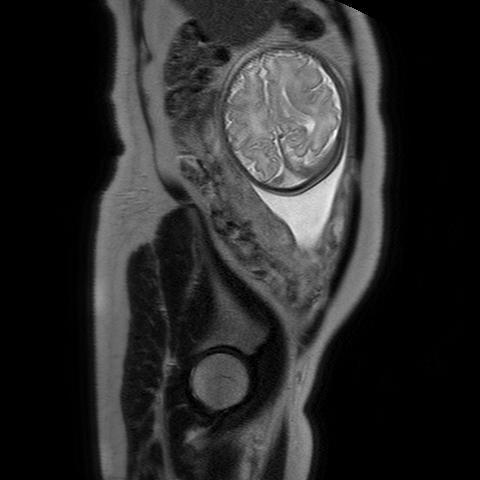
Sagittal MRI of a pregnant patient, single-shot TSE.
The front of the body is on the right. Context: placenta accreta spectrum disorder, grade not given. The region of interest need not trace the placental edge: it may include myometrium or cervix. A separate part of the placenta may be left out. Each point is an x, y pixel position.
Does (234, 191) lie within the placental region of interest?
Yes.
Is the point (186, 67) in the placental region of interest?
No, it lies outside the region.
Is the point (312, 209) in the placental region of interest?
No.